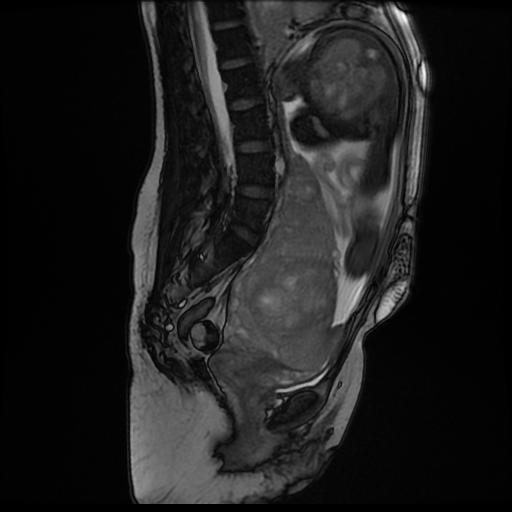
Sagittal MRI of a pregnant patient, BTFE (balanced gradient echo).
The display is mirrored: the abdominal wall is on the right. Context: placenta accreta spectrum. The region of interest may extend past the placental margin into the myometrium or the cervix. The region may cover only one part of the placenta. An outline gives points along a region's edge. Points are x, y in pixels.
- At its thickest the placental region of interest measures about 45% of its long extent.
- It spans about 45% of the picture's height.
Placental region of interest: outline 302,157 289,161 262,247 234,280 225,341 209,358 218,379 243,386 296,383 329,364 344,339 344,326 328,327 332,229 317,177.